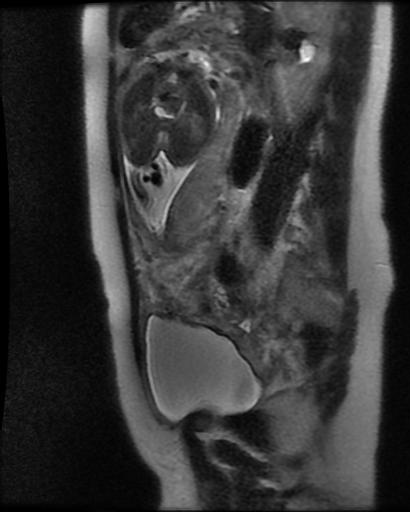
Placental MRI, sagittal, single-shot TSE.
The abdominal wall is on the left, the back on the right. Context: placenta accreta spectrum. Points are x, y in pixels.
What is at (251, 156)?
Maternal bowel.
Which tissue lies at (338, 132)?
Paraspinal muscle.
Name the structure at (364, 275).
Subcutaneous fat.
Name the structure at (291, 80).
Maternal kidney.
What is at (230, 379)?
Maternal bladder.